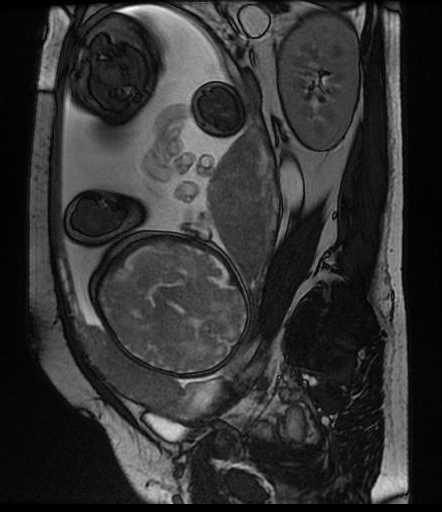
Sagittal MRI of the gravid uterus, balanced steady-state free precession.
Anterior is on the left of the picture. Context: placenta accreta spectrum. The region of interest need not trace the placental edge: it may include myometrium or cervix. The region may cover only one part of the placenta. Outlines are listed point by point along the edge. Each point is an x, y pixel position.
From top to bottom the region of interest for placenta accreta covers roughly 60% of the picture. It takes up about 7% of the picture's area.
{"region of interest for placenta accreta": "outline 250,125 264,133 281,210 263,307 248,368 230,399 206,417 187,422 129,398 100,372 83,341 83,323 127,360 181,387 209,380 228,369 250,301 239,266 215,223 210,185 219,158"}